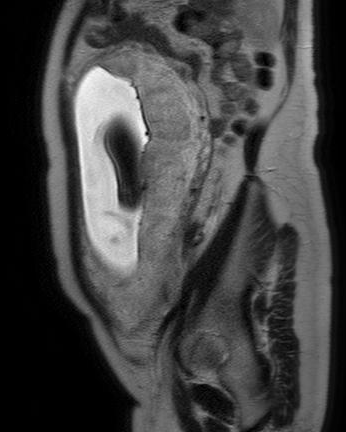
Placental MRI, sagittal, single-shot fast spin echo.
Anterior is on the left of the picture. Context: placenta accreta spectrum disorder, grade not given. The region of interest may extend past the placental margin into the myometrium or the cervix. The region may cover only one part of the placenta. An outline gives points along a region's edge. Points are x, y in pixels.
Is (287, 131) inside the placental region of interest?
No, it is outside.
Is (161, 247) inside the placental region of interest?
Yes, it is inside.
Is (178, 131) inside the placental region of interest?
Yes, it is inside.
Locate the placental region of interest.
Placental region of interest: outline 116,47 142,48 189,69 205,103 211,145 188,213 177,298 146,336 133,336 117,322 88,274 90,244 107,271 134,274 148,207 143,166 151,137 136,84 98,58.